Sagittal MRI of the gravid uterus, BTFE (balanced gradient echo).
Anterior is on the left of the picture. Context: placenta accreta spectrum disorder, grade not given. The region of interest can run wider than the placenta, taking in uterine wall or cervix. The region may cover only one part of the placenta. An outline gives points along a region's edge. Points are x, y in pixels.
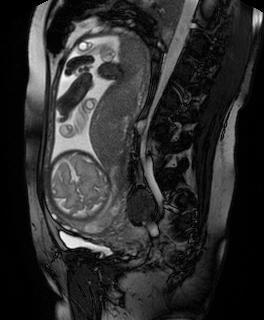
Region of interest for placenta accreta: outline (124, 30) (140, 36) (147, 50) (150, 72) (144, 102) (132, 126) (128, 164) (131, 186) (125, 192) (113, 184) (90, 136) (99, 100) (124, 75).
The region is at most about 25% as thick as it is long.